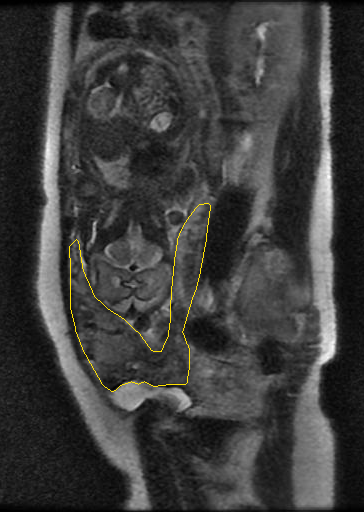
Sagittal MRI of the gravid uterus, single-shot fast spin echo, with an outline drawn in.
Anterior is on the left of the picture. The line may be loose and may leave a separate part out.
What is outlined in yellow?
The placenta accreta region of interest. It spans about 35% of the picture's height.